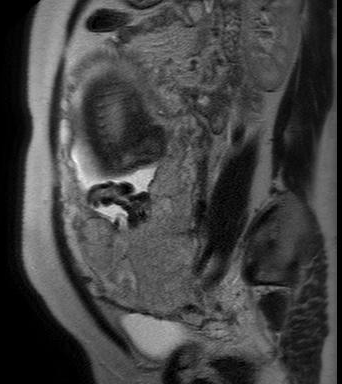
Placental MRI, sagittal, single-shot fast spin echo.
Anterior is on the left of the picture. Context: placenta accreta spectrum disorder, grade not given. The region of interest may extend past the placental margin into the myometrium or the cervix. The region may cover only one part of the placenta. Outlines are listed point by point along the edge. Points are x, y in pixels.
From top to bottom the placenta accreta region of interest covers roughly 70% of the picture.
Position of the placenta accreta region of interest: outline (134, 53) (145, 65) (162, 70) (206, 138) (191, 225) (196, 249) (193, 273) (202, 289) (199, 315) (192, 321) (141, 314) (91, 293) (67, 246) (60, 158) (64, 143) (86, 212) (117, 234) (140, 228) (150, 211) (150, 184) (173, 135) (153, 90) (136, 68).